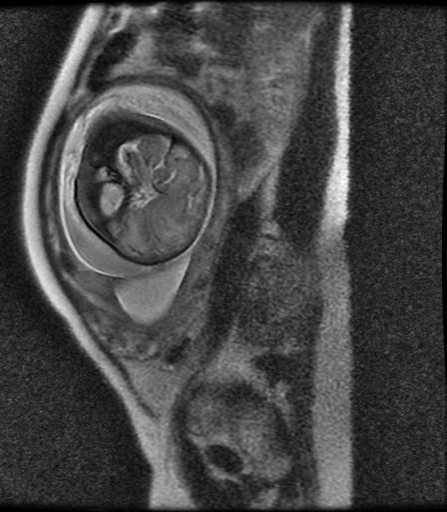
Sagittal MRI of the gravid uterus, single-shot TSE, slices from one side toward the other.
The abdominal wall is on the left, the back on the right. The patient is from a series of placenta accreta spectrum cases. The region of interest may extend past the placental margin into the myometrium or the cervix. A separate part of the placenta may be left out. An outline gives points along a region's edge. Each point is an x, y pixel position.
Image 1: placenta accreta region of interest, outline (192, 254) (203, 254) (212, 261) (201, 327) (196, 336) (176, 343) (168, 353) (140, 361) (112, 354) (99, 341) (69, 296) (63, 275) (89, 270) (101, 277) (123, 278) (110, 286) (111, 291) (123, 311) (136, 324) (145, 326) (163, 320) (171, 309).
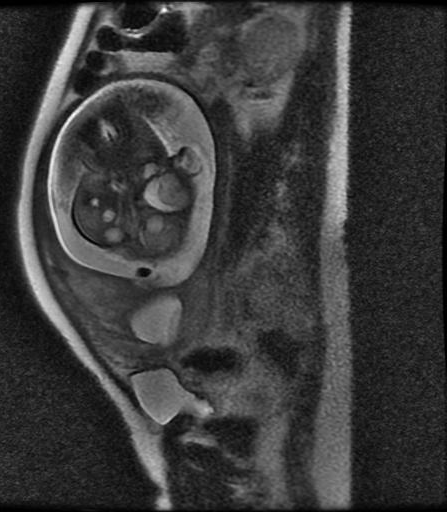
Image 2: region of interest, outline (47, 214) (50, 221) (52, 217) (57, 241) (75, 264) (131, 280) (138, 289) (148, 291) (129, 318) (130, 328) (144, 342) (158, 346) (176, 344) (185, 315) (181, 298) (174, 292) (192, 274) (210, 239) (215, 304) (207, 326) (176, 362) (149, 369) (127, 366) (102, 349) (69, 314) (45, 264).
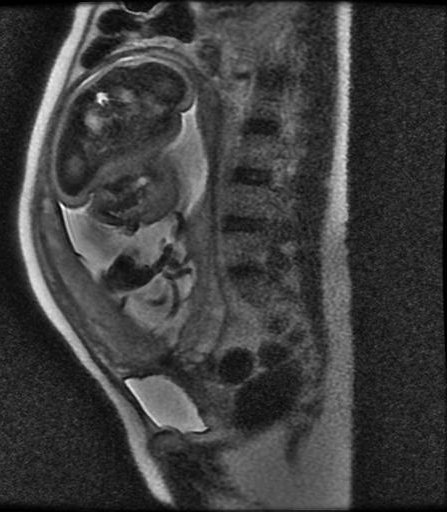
Image 3: region of interest, outline (212, 190) (215, 271) (225, 316) (214, 347) (194, 372) (119, 370) (55, 289) (41, 224) (45, 201) (49, 194) (70, 251) (116, 308) (143, 334) (175, 349) (200, 271) (187, 246) (188, 225).
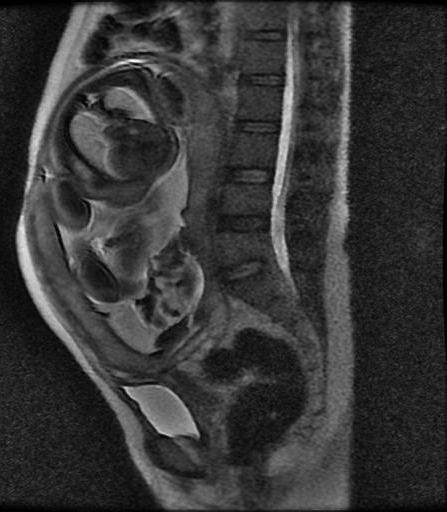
Image 4: region of interest, outline (200, 83) (219, 104) (224, 134) (208, 226) (211, 261) (228, 304) (226, 325) (200, 366) (212, 384) (225, 385) (231, 391) (216, 409) (208, 411) (165, 383) (121, 378) (109, 368) (60, 302) (47, 278) (35, 238) (40, 196) (45, 197) (67, 269) (77, 281) (84, 301) (119, 341) (132, 352) (155, 355) (186, 340) (197, 326) (209, 284) (204, 259) (186, 223) (192, 185) (189, 124) (195, 113).
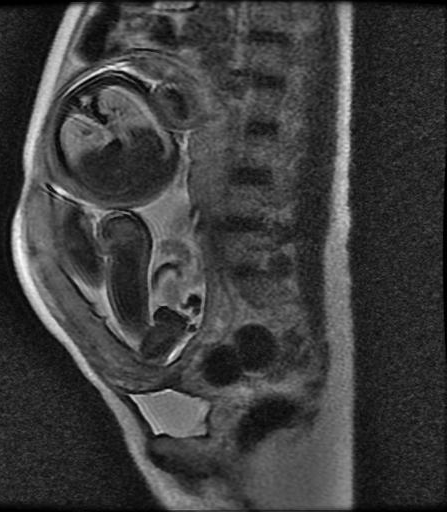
Image 5: region of interest, outline (149, 55) (195, 76) (227, 113) (227, 136) (217, 173) (216, 214) (222, 276) (233, 313) (203, 360) (178, 382) (134, 391) (113, 381) (56, 299) (27, 240) (25, 207) (47, 190) (59, 269) (136, 361) (146, 366) (169, 366) (184, 354) (204, 316) (202, 213) (193, 198) (189, 172) (194, 134) (208, 105) (195, 82) (151, 76) (145, 71) (139, 61).
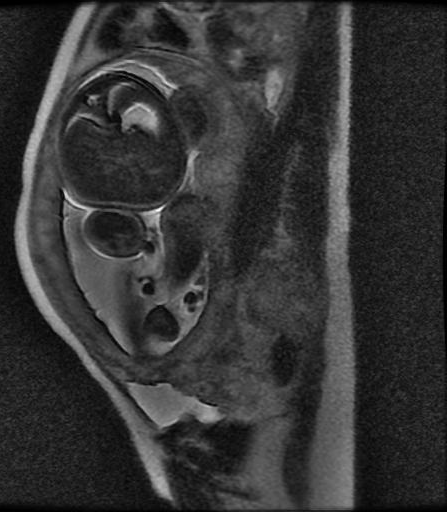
Image 6: region of interest, outline (162, 55) (192, 60) (214, 74) (239, 106) (248, 140) (234, 223) (232, 328) (195, 376) (175, 383) (135, 377) (86, 343) (63, 319) (35, 255) (37, 187) (45, 139) (52, 179) (58, 190) (67, 266) (110, 338) (129, 358) (163, 358) (200, 318) (205, 308) (207, 261) (217, 215) (203, 191) (198, 170) (217, 140) (222, 117) (211, 99) (161, 67).
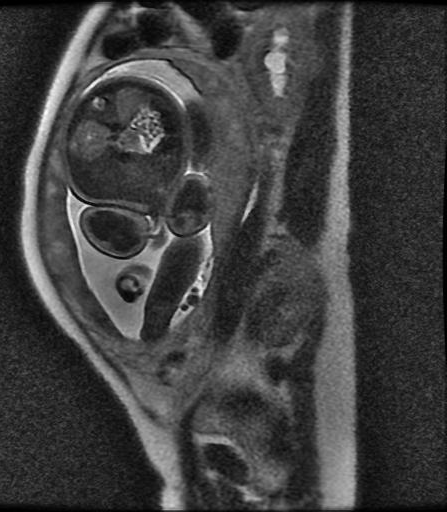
Image 7: region of interest, outline (189, 57) (210, 62) (239, 85) (252, 112) (257, 149) (255, 183) (236, 223) (215, 323) (207, 342) (205, 369) (179, 382) (153, 377) (124, 358) (86, 325) (64, 296) (44, 257) (41, 186) (53, 143) (64, 185) (66, 219) (81, 274) (122, 338) (133, 344) (144, 344) (160, 340) (182, 326) (203, 299) (211, 275) (215, 169) (225, 133) (223, 116) (217, 105) (181, 68) (178, 58).
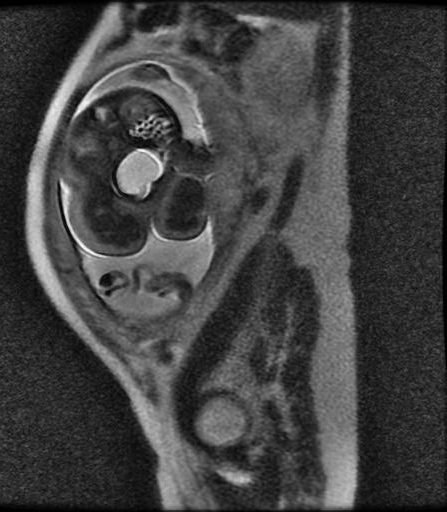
Image 8: region of interest, outline (178, 56) (214, 81) (226, 95) (246, 126) (258, 165) (209, 300) (187, 335) (171, 340) (142, 338) (122, 345) (88, 317) (59, 272) (50, 244) (50, 182) (51, 178) (56, 181) (61, 220) (76, 250) (82, 273) (99, 302) (127, 320) (159, 321) (174, 317) (192, 299) (210, 260) (214, 233) (209, 190) (218, 163) (201, 99) (182, 75).